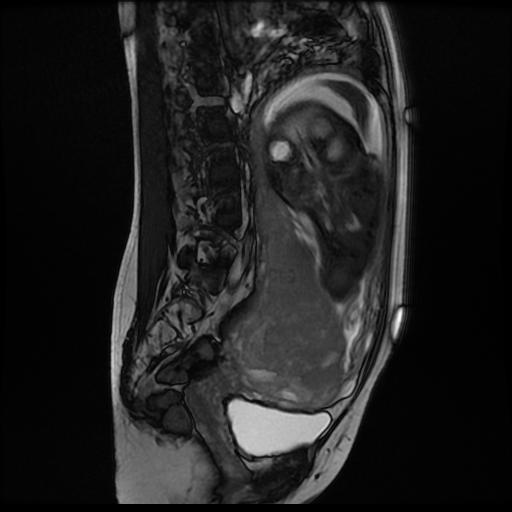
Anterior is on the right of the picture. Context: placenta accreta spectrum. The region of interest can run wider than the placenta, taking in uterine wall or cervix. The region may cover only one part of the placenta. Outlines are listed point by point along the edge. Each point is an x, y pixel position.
Sagittal MRI of a pregnant patient, balanced turbo field echo.
Measurements: The placenta accreta region of interest is at most about 50% as thick as it is long.
Placenta accreta region of interest: outline 265,182 253,200 254,292 225,331 220,368 248,398 305,413 322,409 335,393 344,341 310,258.